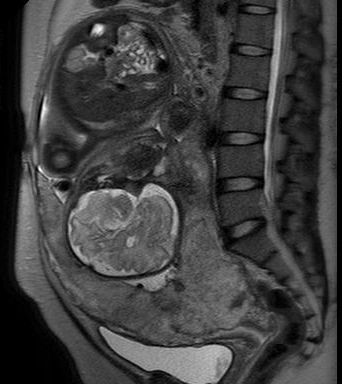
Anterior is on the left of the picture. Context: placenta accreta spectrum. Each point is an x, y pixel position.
Sagittal MRI of a pregnant patient, single-shot turbo spin echo (ssh-TSE).
{"maternal bowel": "(185, 53)", "fetal trunk": "(112, 103)", "fetal brain": "(156, 214), (99, 241) and (148, 257)", "placenta": "(121, 315)", "maternal bladder": "(195, 361)"}